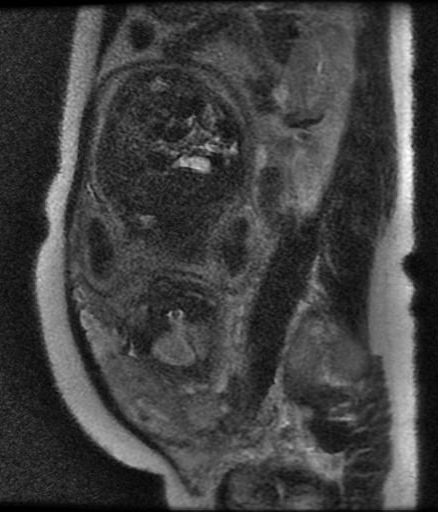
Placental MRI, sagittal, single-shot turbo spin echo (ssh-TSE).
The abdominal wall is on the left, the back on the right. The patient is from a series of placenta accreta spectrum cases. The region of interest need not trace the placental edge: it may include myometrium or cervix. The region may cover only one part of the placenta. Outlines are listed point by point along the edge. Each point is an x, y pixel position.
Placenta accreta region of interest: outline (82, 301) (123, 332) (126, 349) (135, 360) (170, 374) (183, 392) (214, 384) (226, 394) (216, 440) (197, 443) (153, 433) (120, 409) (90, 350) (78, 304).
The region fills about 4% of the picture.